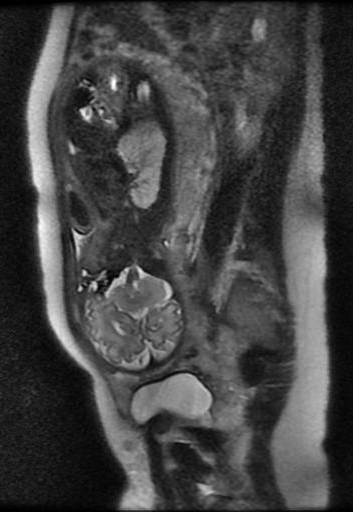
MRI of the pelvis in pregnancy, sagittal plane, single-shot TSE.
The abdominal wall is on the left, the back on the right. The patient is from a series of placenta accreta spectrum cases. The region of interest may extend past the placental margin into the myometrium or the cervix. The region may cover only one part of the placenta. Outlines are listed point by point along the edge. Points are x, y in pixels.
- The placenta accreta region of interest takes up about 5% of the picture's area.
Placenta accreta region of interest: outline (149, 54) (172, 58) (196, 72) (209, 100) (217, 133) (218, 167) (206, 204) (192, 270) (192, 278) (209, 311) (205, 334) (194, 355) (176, 363) (187, 338) (184, 302) (173, 276) (167, 245) (174, 214) (179, 160) (177, 118) (163, 83) (148, 69) (141, 56).